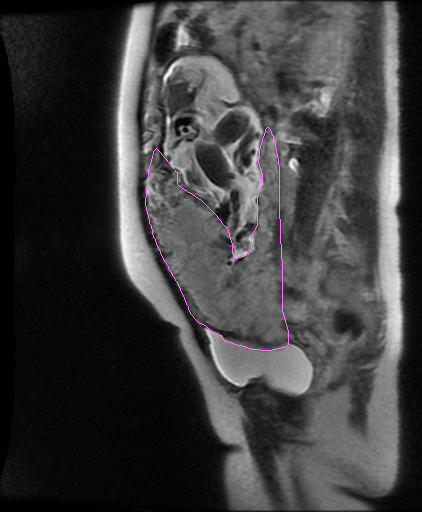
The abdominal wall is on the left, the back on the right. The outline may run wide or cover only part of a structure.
MRI of the pelvis in pregnancy, sagittal plane, single-shot turbo spin echo, with an outline drawn in.
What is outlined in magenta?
The placental region of interest. From top to bottom the region covers roughly 45% of the picture. It takes up about 7% of the picture's area.